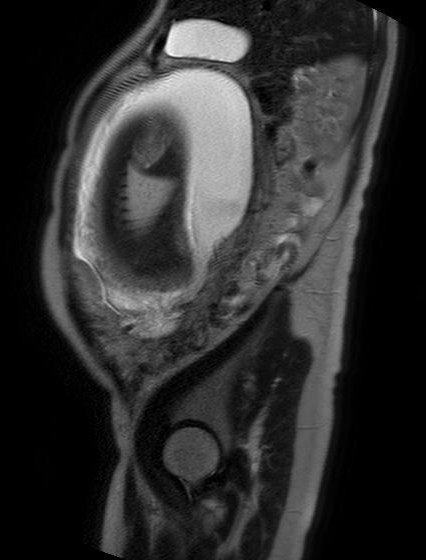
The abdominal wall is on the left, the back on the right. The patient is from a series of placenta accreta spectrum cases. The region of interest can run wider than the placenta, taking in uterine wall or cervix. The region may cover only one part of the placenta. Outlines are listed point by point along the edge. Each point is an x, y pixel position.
Sagittal MRI of the gravid uterus, single-shot turbo spin echo (ssh-TSE).
Placenta accreta region of interest: outline 241,232 239,261 203,337 185,356 167,366 157,368 141,363 138,375 122,373 78,304 72,282 74,261 83,262 94,273 100,297 125,335 143,343 163,341 180,328 188,306 212,273 225,245.
- The region fills about 3% of the picture.
- It spans about 25% of the picture's height.